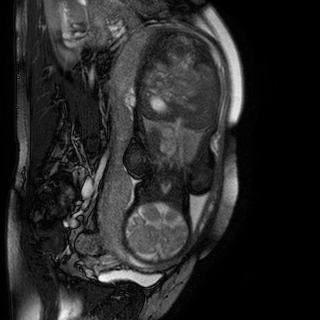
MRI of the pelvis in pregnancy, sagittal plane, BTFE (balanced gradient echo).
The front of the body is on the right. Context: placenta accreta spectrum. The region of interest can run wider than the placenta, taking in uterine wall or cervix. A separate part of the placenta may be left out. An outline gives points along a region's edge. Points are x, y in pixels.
- The placenta accreta region of interest takes up about 5% of the picture's area.
- It spans about 75% of the picture's height.
Position of the placenta accreta region of interest: outline (156, 22) (144, 25) (128, 38) (117, 57) (109, 80) (111, 136) (103, 180) (95, 205) (95, 221) (102, 250) (111, 251) (122, 261) (125, 261) (125, 254) (120, 247) (118, 228) (130, 188) (122, 169) (120, 154) (130, 135) (130, 114) (123, 102) (141, 42).